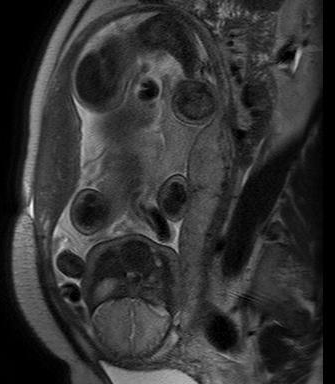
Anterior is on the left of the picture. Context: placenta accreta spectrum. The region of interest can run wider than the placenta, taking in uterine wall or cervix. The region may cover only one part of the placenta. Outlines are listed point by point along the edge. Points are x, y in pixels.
Sagittal MRI of a pregnant patient, single-shot turbo spin echo (ssh-TSE).
Position of the placental region of interest: outline 226,115 235,145 234,175 226,214 208,269 198,321 192,331 198,339 209,344 215,358 198,377 171,365 182,330 184,308 185,270 179,246 193,206 194,189 189,163 194,145 203,130.
At its thickest the region measures about 15% of its long extent.